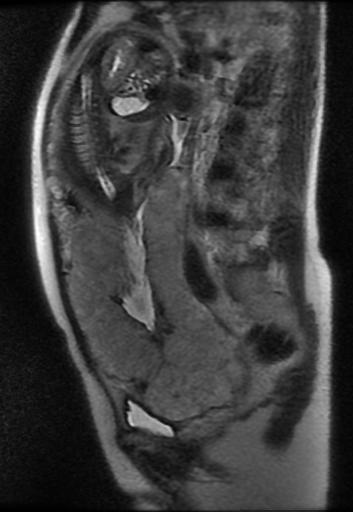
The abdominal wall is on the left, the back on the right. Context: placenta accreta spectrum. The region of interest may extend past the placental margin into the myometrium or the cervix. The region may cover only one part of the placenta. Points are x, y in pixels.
Placental MRI, sagittal, single-shot turbo spin echo.
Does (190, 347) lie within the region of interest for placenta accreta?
Yes, it lies within the region.
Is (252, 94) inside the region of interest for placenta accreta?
No.
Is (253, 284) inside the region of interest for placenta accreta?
No, it lies outside the region.